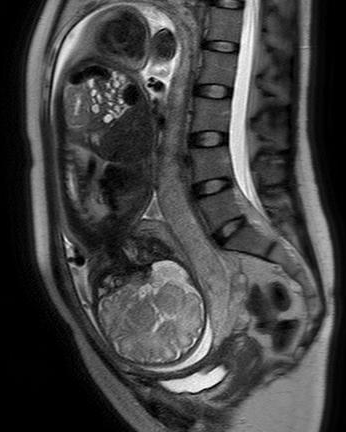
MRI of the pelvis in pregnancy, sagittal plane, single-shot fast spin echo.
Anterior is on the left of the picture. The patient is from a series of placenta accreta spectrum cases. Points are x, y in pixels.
Maternal vertebral body: (225, 28).
Placenta: (172, 155).
Fetal trunk: (126, 174).
Fetal face or neck: (120, 266).
Fetal brain: (138, 316).
Subcutaneous fat: (292, 396).